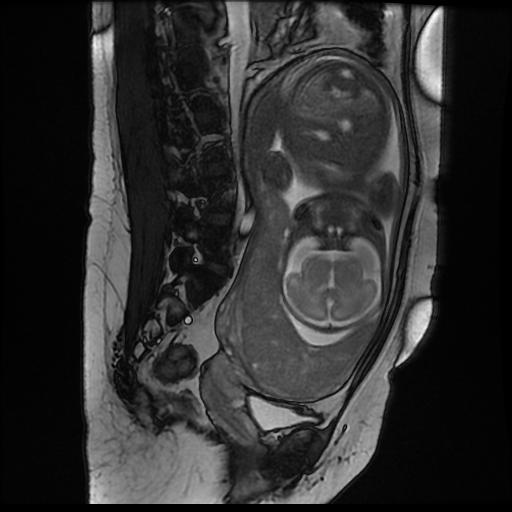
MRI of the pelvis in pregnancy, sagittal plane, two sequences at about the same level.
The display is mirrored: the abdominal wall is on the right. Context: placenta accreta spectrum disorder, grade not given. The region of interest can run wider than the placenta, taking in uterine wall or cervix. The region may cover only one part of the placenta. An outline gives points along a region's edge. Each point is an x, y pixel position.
Image 1, balanced turbo field echo: placenta accreta region of interest, outline 259,193 252,193 249,242 215,328 226,360 248,389 271,400 316,399 338,391 351,375 380,315 333,344 317,348 301,340 280,305 277,266 286,209 273,194.
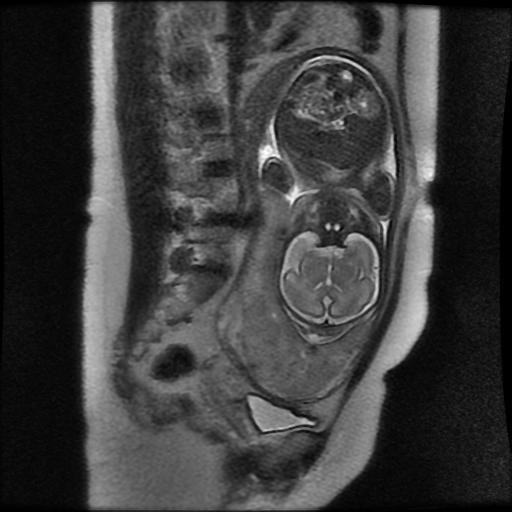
Image 2, single-shot turbo spin echo (ssh-TSE): region of interest, outline 264,186 253,191 257,216 247,250 217,311 217,332 230,358 255,387 288,404 315,401 335,390 354,367 368,342 370,325 357,325 324,344 311,344 293,328 277,302 272,277 286,202.